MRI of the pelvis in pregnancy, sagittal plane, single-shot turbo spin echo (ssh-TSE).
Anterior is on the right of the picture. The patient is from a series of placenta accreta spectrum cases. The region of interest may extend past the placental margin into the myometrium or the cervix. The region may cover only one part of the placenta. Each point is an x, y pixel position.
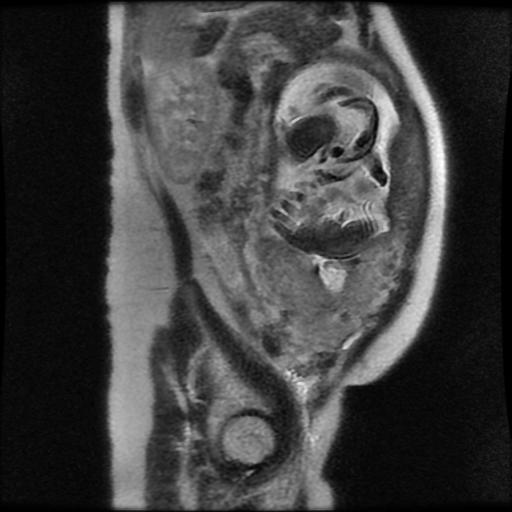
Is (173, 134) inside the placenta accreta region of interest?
No, it lies outside the region.
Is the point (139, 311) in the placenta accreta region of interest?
No, it is outside.
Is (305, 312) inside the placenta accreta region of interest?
Yes, it lies within the region.